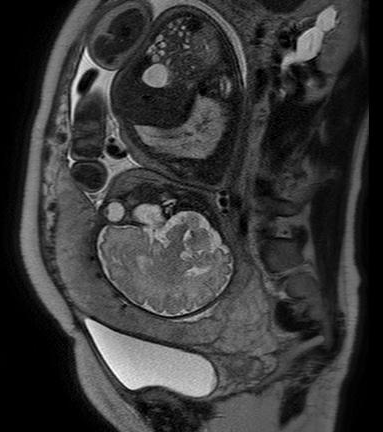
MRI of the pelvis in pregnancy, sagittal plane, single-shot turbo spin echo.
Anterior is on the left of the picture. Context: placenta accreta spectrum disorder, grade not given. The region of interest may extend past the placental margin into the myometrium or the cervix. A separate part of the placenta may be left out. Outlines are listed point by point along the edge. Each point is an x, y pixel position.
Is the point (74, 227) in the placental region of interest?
Yes, it lies within the region.
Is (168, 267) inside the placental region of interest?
No, it lies outside the region.
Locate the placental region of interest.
Placental region of interest: outline (62, 161) (92, 209) (96, 277) (118, 301) (170, 323) (209, 320) (223, 304) (244, 255) (257, 266) (268, 297) (268, 323) (257, 342) (237, 352) (208, 353) (105, 325) (76, 307) (54, 282) (42, 249) (42, 199) (49, 173).